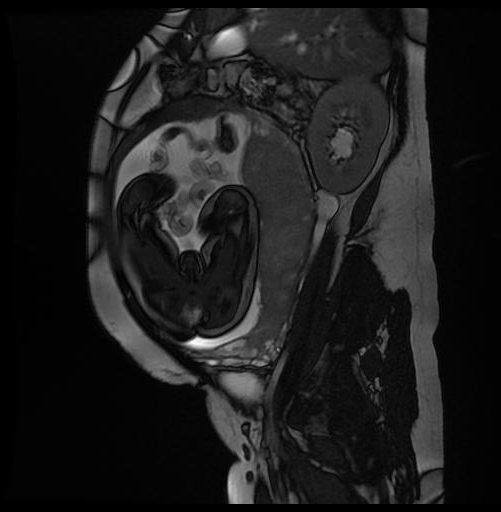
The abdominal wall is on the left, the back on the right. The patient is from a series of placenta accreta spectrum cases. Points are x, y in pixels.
MRI of the pelvis in pregnancy, sagittal plane, balanced steady-state free precession.
Maternal kidney: (354, 103) and (350, 176).
Placenta: (286, 192).
Iliopsoas muscle: (295, 378).
Gluteal muscle: (388, 448).